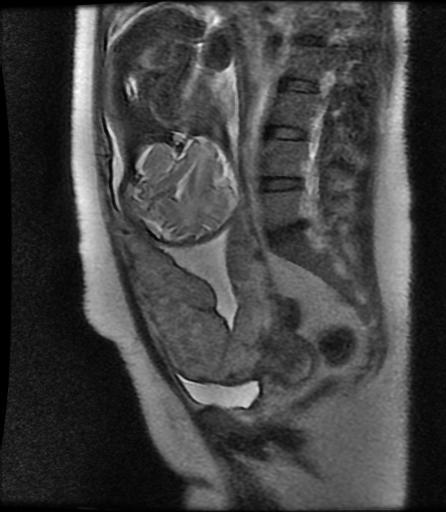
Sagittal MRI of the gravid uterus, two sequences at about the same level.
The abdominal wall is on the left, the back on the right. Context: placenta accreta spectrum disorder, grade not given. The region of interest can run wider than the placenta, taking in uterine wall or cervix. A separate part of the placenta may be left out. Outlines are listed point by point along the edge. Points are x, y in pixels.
Image 1, single-shot turbo spin echo: region of interest for placenta accreta, outline 243,192 267,266 275,317 310,345 310,365 291,385 265,372 256,380 231,385 194,382 174,370 152,335 124,260 116,214 126,217 139,237 208,288 211,307 229,334 240,307 227,263 227,241.
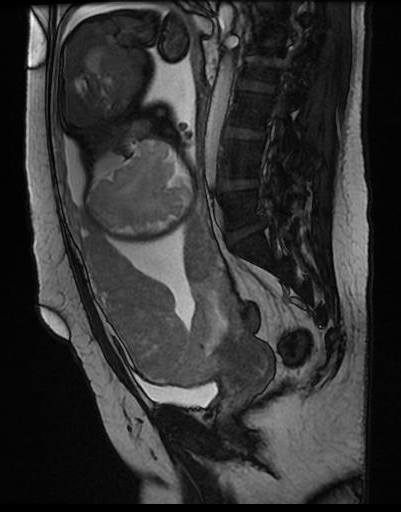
Image 2, balanced steady-state free precession: region of interest, outline 203,183 218,248 240,300 244,330 252,339 269,345 273,360 270,375 234,389 224,389 212,378 191,387 145,380 96,300 83,258 82,240 87,231 105,239 140,273 170,293 173,312 184,328 191,330 197,300 185,273 184,246 199,209.